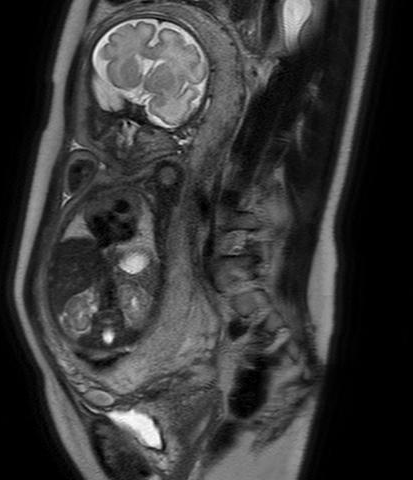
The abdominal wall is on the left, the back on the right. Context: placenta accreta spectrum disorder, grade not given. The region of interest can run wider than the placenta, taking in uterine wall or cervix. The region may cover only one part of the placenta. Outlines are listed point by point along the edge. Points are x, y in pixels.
Sagittal MRI of a pregnant patient, single-shot fast spin echo.
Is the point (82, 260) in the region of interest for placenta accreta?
No.
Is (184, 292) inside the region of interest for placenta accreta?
Yes, it is inside.
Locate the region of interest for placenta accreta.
Region of interest for placenta accreta: outline 179,2 208,9 224,23 236,47 242,94 225,149 198,191 195,208 198,276 213,317 212,353 205,366 154,391 136,393 99,380 75,358 90,365 119,360 147,340 160,317 170,226 181,198 187,157 213,98 216,69 207,44 181,17 138,11 104,20 133,4.